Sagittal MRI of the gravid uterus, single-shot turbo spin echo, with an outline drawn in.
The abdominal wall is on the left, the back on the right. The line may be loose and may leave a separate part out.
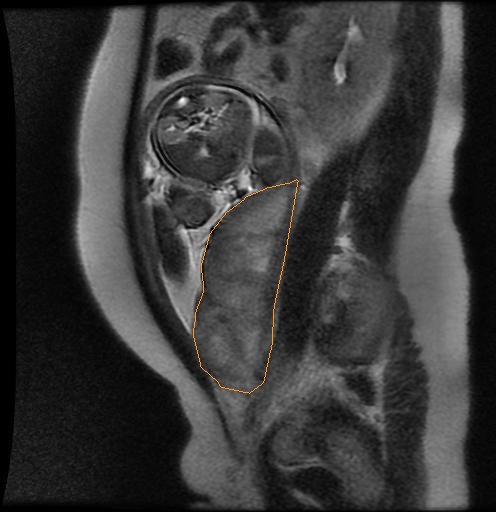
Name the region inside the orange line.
The placenta accreta region of interest. It fills about 5% of the picture. At its thickest the region measures about 35% of its long extent.